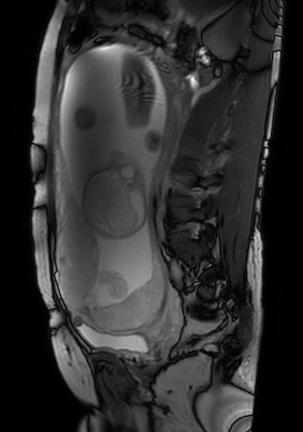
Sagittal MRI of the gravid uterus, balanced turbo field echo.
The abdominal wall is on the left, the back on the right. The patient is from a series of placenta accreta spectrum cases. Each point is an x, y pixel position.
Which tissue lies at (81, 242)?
Placenta.
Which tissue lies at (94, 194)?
Fetal brain.
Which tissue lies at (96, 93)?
Amniotic fluid.
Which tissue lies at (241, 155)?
Paraspinal muscle.
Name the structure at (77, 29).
Maternal bowel.